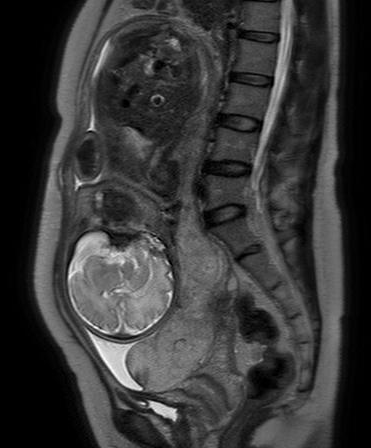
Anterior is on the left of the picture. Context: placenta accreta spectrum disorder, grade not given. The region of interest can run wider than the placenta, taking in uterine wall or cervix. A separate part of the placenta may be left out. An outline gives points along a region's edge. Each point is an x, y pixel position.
Sagittal MRI of a pregnant patient, single-shot fast spin echo.
Position of the placental region of interest: outline (207, 116) (207, 141) (191, 193) (196, 218) (209, 240) (223, 248) (231, 268) (235, 305) (229, 362) (239, 380) (236, 405) (223, 420) (211, 421) (183, 402) (154, 394) (127, 369) (130, 350) (153, 343) (177, 311) (184, 160).
- The region takes up about 8% of the picture's area.
- It spans about 70% of the picture's height.